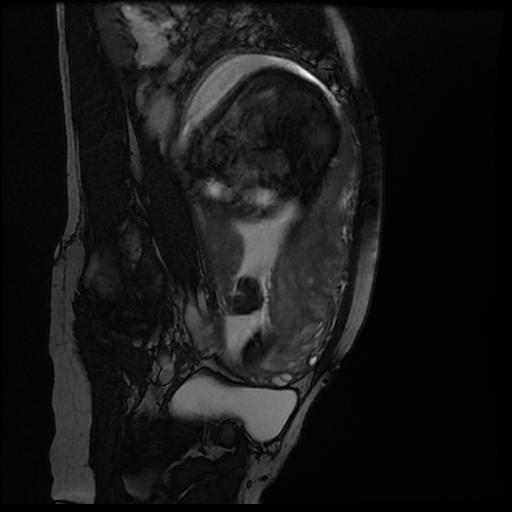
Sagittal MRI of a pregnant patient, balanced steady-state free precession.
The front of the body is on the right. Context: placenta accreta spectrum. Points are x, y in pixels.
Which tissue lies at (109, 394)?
Gluteal muscle.
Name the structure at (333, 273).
Placenta.
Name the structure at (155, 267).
Iliopsoas muscle.
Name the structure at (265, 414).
Maternal bladder.
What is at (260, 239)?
Amniotic fluid.